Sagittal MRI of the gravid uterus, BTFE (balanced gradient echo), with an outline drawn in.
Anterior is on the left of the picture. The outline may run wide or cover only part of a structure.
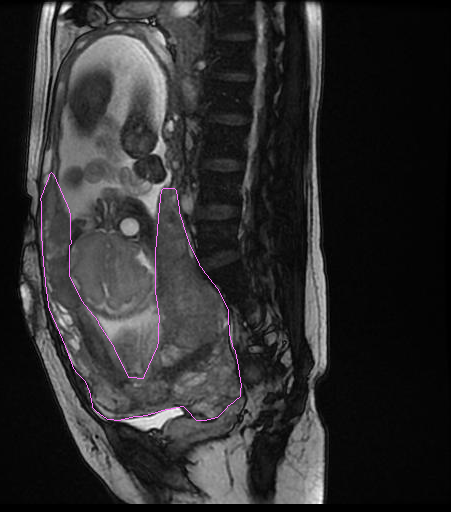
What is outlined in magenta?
The region of interest for placenta accreta. It takes up about 9% of the picture's area. It spans about 50% of the picture's height.